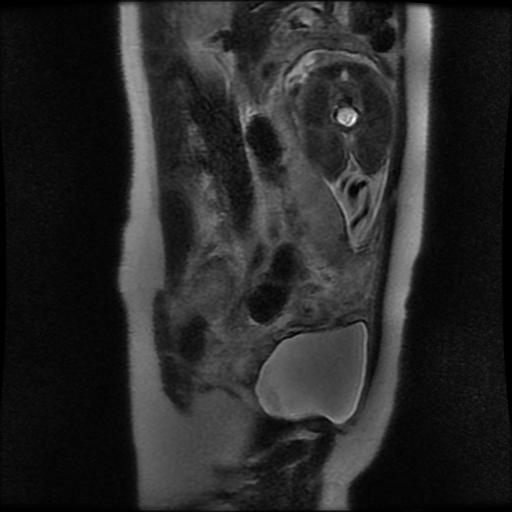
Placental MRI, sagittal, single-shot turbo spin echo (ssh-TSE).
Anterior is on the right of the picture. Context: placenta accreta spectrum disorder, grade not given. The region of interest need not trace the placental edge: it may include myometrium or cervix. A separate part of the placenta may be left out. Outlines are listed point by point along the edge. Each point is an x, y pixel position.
Placenta accreta region of interest: outline (280, 76) (273, 106) (285, 166) (291, 239) (297, 255) (315, 276) (339, 269) (350, 248) (343, 214) (306, 162) (295, 136).
The region is at most about 25% as thick as it is long. It takes up about 2% of the picture's area.